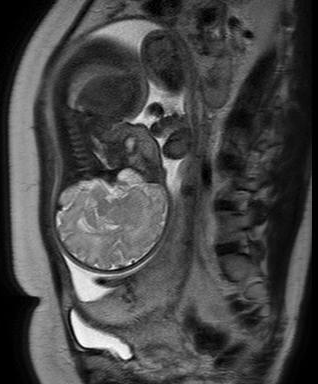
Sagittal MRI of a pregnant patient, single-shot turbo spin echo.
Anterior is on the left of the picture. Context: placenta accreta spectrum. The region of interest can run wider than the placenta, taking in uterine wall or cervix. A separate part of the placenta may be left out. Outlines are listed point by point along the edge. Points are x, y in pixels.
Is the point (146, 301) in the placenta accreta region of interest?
Yes, it lies within the region.
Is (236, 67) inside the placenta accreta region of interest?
No.
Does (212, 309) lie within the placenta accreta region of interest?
No, it is outside.
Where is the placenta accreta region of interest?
Placenta accreta region of interest: outline 193,162 198,172 190,267 172,296 172,312 189,344 161,359 141,358 125,339 90,322 77,301 100,301 149,267 171,233 185,170.